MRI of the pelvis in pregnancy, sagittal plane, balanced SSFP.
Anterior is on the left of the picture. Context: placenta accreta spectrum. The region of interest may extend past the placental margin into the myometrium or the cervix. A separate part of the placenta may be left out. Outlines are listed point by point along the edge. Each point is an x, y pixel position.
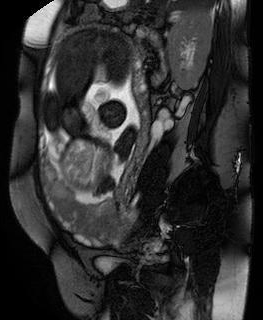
Position of the region of interest for placenta accreta: outline 43,153 48,158 49,165 55,169 58,180 67,187 77,202 100,204 106,202 120,185 128,187 127,208 132,216 118,246 113,243 93,246 80,241 64,226 53,212 45,194.
From top to bottom the region covers roughly 30% of the picture. It fills about 4% of the picture.